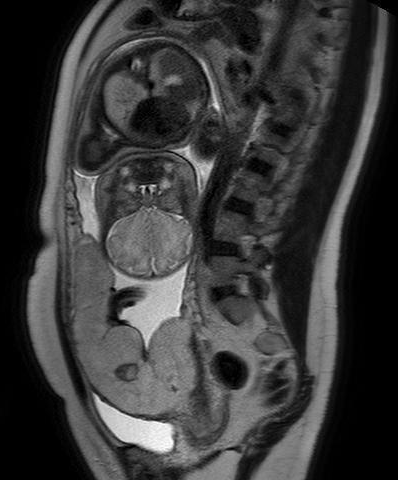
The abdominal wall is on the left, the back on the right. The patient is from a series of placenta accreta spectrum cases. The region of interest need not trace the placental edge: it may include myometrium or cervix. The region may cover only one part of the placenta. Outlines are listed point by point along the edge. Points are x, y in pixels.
Placental MRI, sagittal, single-shot turbo spin echo (ssh-TSE).
- At its thickest the placental region of interest measures about 30% of its long extent.
- It fills about 8% of the picture.
Position of the placental region of interest: outline 83,236 99,244 112,273 109,326 138,331 145,357 163,322 183,316 203,327 211,343 207,373 224,396 224,413 212,433 200,437 174,420 126,412 82,371 65,318 64,253.